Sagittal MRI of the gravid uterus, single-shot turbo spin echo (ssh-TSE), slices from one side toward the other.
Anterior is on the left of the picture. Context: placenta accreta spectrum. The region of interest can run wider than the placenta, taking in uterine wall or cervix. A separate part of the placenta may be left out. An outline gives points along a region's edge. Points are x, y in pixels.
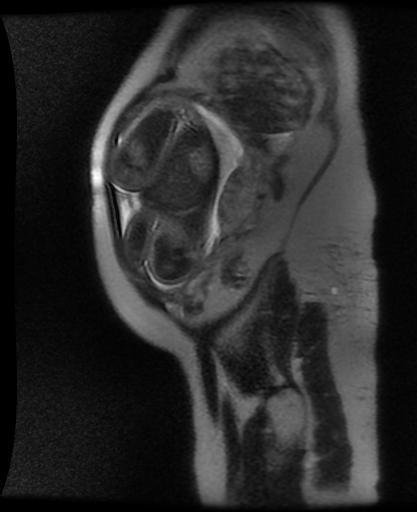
Image 1: placenta accreta region of interest, outline 245,151 261,174 261,203 241,234 226,240 220,236 220,204.
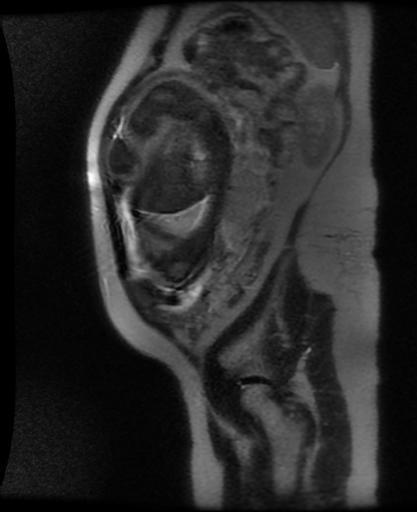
Image 2: region of interest, outline 252,118 262,142 267,180 253,235 231,267 218,270 215,244 238,151.
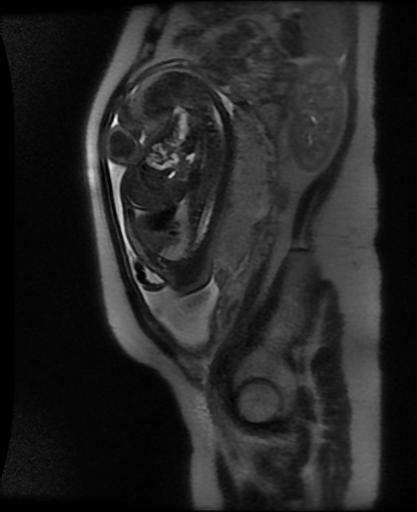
Image 3: region of interest, outline 244,98 274,147 276,180 265,218 249,252 234,279 222,292 214,266 218,238 234,187 237,141 234,104.
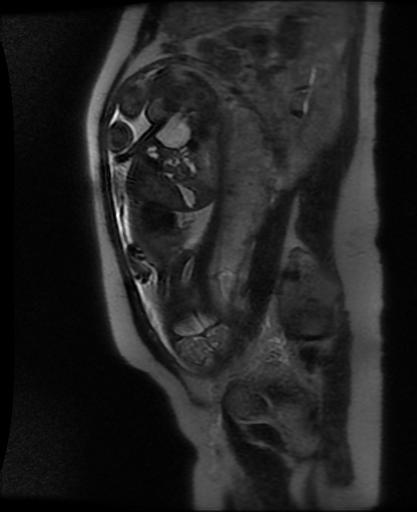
Image 4: region of interest, outline 243,97 263,128 265,191 236,310 218,284 217,269 231,114.
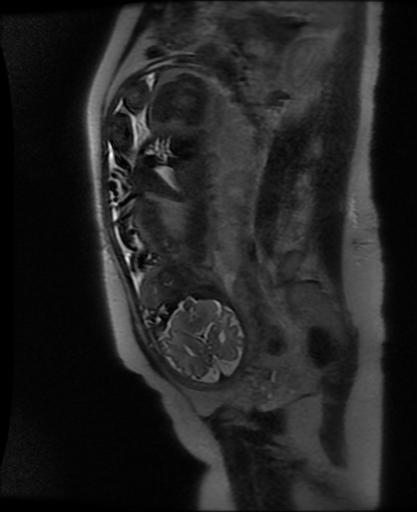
Image 5: region of interest, outline 221,78 261,134 235,287 224,282 217,242 214,102.
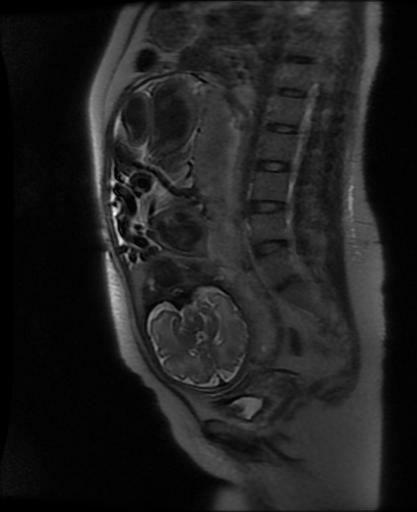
Image 6: region of interest, outline 209,75 231,92 249,115 241,154 240,202 253,271 279,331 268,362 274,369 297,371 300,386 299,392 279,400 263,396 248,383 254,359 247,316 218,275 208,246 194,151.
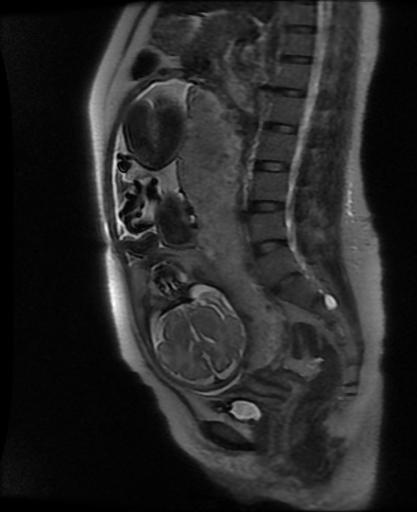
Image 7: region of interest, outline 208,78 247,119 239,201 263,287 283,320 281,350 272,366 293,371 307,382 274,404 232,390 239,387 247,359 247,320 223,289 200,244 204,220 188,194 179,160 187,138 191,89.
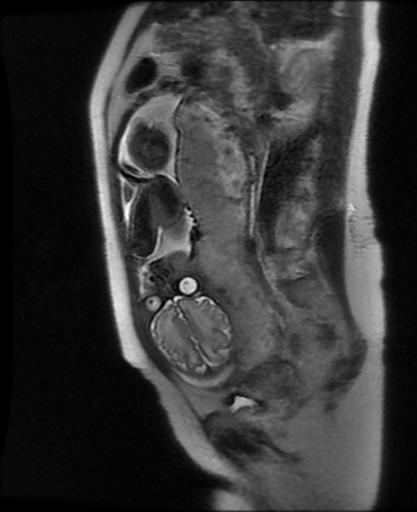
Image 8: region of interest, outline 200,90 232,110 247,141 252,238 286,308 274,358 294,369 292,396 280,402 234,382 240,339 233,315 198,263 196,219 179,173 177,106 186,92.
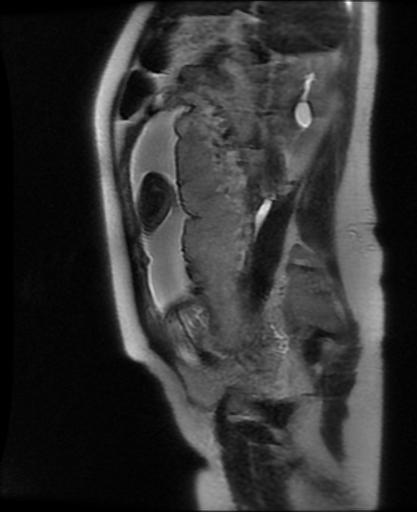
Image 9: region of interest, outline 181,88 214,102 231,126 244,171 249,256 243,288 264,323 251,344 212,346 209,304 184,266 183,232 187,220 197,217 181,187 176,126 193,107 167,100.
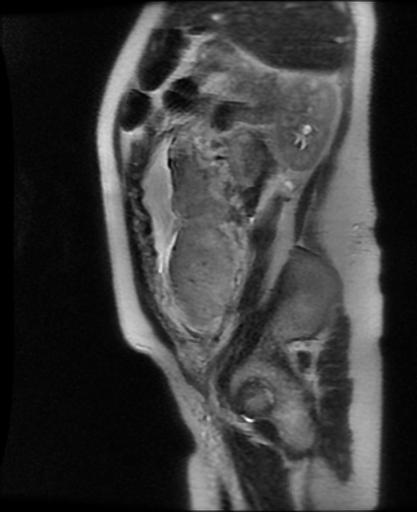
Image 10: region of interest, outline 200,117 230,148 246,218 237,308 213,337 181,323 154,286 185,234 172,213 172,138.
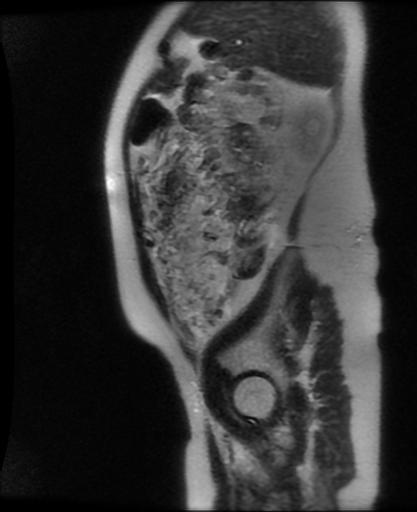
Image 11: region of interest, outline 182,153 216,167 235,241 234,272 220,309 206,318 182,318 155,233 150,171.
The region is largest on image 8.